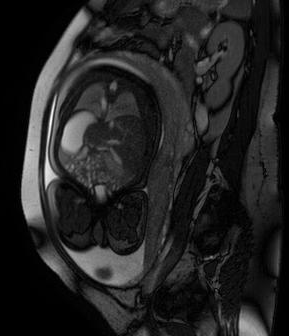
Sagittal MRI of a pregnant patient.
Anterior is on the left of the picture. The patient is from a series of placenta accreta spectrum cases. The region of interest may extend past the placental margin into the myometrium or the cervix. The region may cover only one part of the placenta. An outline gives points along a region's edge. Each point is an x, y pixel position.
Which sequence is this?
Balanced SSFP.
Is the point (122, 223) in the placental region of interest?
No.
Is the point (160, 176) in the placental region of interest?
Yes, it lies within the region.
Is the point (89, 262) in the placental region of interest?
No, it is outside.
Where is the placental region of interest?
Placental region of interest: outline 163,142 171,163 169,198 152,267 144,276 148,183 151,167.